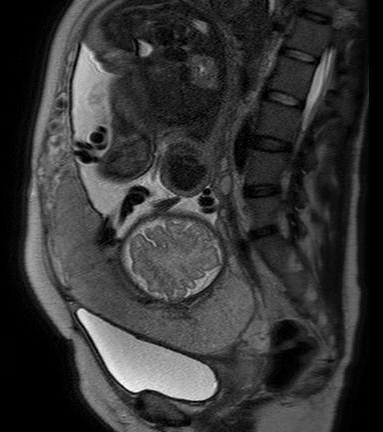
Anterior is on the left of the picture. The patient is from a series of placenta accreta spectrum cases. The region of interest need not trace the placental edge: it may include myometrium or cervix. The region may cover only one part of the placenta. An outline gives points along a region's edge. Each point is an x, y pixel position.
Sagittal MRI of the gravid uterus, single-shot TSE.
The region of interest for placenta accreta takes up about 10% of the picture's area.
Region of interest for placenta accreta: outline (71, 160) (100, 215) (98, 245) (140, 301) (186, 312) (222, 284) (227, 254) (221, 217) (253, 288) (255, 311) (244, 331) (246, 344) (266, 360) (245, 393) (194, 356) (149, 341) (68, 296) (53, 267) (46, 219) (53, 186).